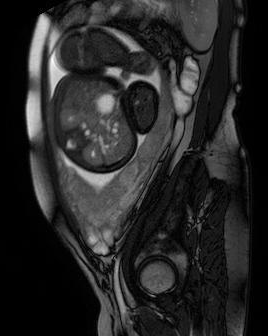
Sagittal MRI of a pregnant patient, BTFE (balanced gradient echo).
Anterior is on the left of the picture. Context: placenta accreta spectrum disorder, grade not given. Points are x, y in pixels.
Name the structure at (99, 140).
Fetal trunk.
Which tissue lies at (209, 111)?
Iliopsoas muscle.
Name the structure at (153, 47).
Maternal bowel.
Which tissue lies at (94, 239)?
Placenta.
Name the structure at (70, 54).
Fetal limb.